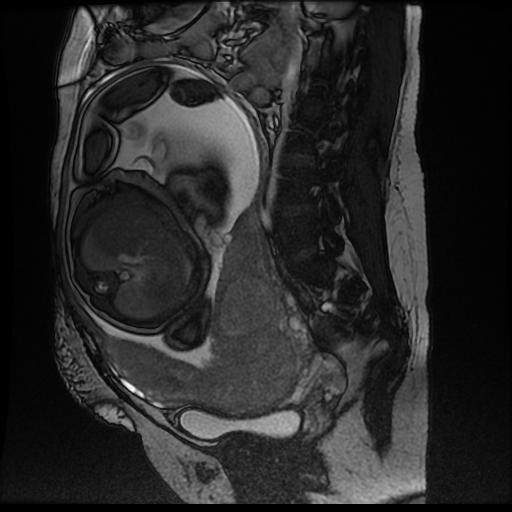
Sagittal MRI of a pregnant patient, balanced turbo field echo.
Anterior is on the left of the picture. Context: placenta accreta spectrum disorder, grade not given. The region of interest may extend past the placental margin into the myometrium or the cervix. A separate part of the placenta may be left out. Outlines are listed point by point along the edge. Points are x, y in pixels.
Position of the region of interest for placenta accreta: outline 255,203 271,256 320,352 337,355 343,365 339,400 314,416 282,409 235,419 207,407 158,408 114,378 98,341 116,338 206,368 229,235.
At its thickest the region measures about 40% of its long extent.